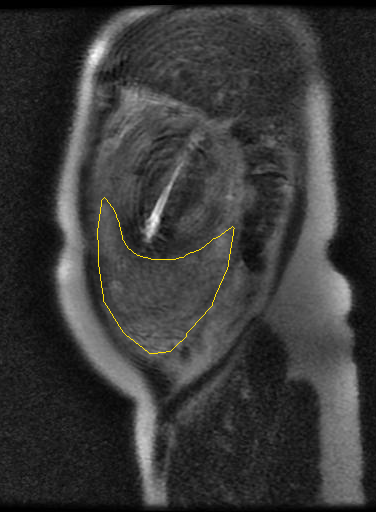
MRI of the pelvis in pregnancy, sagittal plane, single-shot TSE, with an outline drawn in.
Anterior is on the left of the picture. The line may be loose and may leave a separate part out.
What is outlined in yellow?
The placenta accreta region of interest. At its thickest the region measures about 50% of its long extent.